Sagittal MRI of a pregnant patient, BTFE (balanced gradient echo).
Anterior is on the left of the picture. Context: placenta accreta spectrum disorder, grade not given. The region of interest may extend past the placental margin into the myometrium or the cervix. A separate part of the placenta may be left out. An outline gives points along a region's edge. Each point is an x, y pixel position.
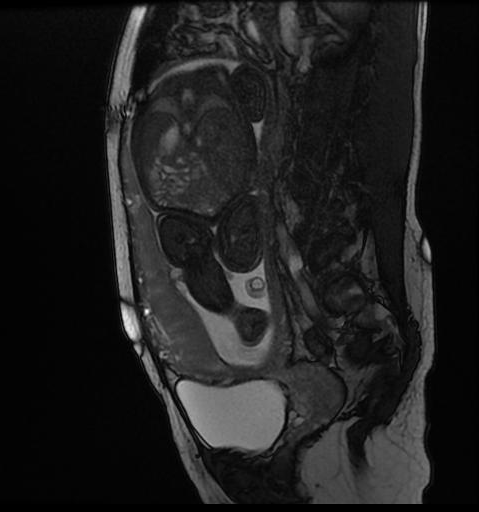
The region of interest for placenta accreta spans about 55% of the picture's height.
Position of the region of interest for placenta accreta: outline (120, 147) (130, 156) (163, 260) (215, 352) (245, 369) (319, 363) (338, 377) (340, 411) (317, 425) (293, 424) (280, 381) (253, 376) (225, 388) (182, 376) (161, 360) (149, 337) (128, 246).